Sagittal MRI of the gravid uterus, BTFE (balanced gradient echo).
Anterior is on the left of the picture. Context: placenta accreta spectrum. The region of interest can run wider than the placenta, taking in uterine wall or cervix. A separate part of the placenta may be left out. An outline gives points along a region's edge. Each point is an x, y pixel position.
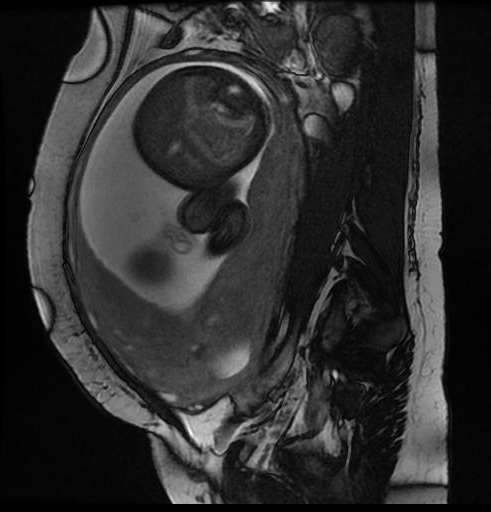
The region of interest for placenta accreta takes up about 10% of the picture's area.
Region of interest for placenta accreta: outline 291,109 304,146 303,179 257,368 247,381 195,413 174,407 122,362 86,310 72,260 69,217 74,193 81,227 105,267 159,308 191,313 209,370 232,375 248,359 252,339 221,353 212,345 197,310 252,221 250,183 282,117.